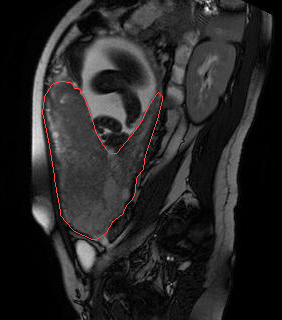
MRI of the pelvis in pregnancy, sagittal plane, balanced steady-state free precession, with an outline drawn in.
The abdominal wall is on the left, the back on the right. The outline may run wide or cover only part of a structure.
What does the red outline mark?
The placental region of interest. It fills about 10% of the picture. It spans about 50% of the picture's height.